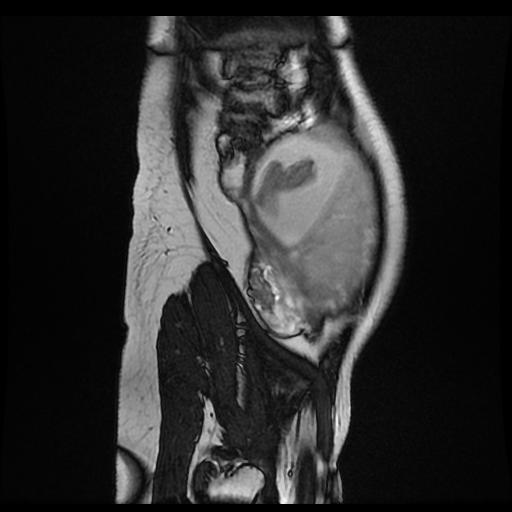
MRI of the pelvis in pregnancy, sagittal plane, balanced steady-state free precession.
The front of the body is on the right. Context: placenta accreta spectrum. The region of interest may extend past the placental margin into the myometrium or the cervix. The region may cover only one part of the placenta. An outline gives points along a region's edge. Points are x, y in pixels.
Placenta accreta region of interest: outline 346,156 334,200 284,257 300,288 328,307 355,290 376,221 369,182 356,159.
- The region takes up about 3% of the picture's area.
- It is at most about 45% as thick as it is long.